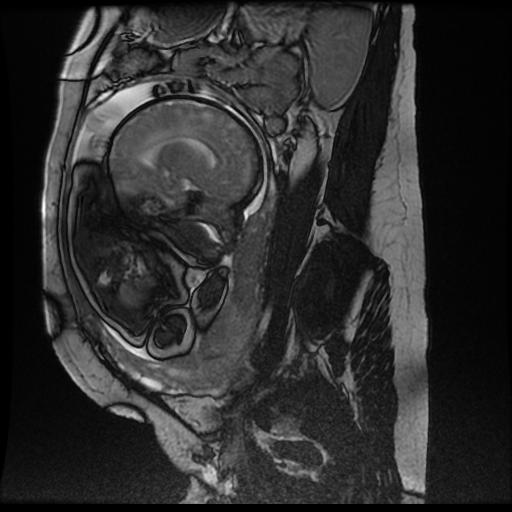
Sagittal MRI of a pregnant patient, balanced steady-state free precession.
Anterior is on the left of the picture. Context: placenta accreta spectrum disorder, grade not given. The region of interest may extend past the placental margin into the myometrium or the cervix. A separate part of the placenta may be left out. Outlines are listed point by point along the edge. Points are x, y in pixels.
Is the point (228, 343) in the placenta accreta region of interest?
Yes.
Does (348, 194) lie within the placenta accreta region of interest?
No, it is outside.
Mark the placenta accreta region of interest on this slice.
Placenta accreta region of interest: outline 270,211 263,252 263,290 248,361 251,370 246,381 236,390 217,397 208,392 201,397 192,393 160,394 141,385 107,350 107,334 133,359 161,365 191,355 201,335 208,331 225,306 237,244 247,224.